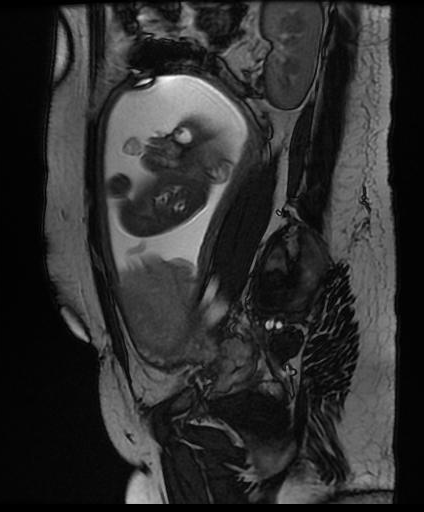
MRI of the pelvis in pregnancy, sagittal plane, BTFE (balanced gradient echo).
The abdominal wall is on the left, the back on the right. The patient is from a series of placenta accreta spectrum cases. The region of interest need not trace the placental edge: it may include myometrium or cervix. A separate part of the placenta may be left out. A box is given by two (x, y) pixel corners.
Region of interest for placenta accreta: box (110, 254)-(199, 366).
Measurements: The region takes up about 3% of the picture's area.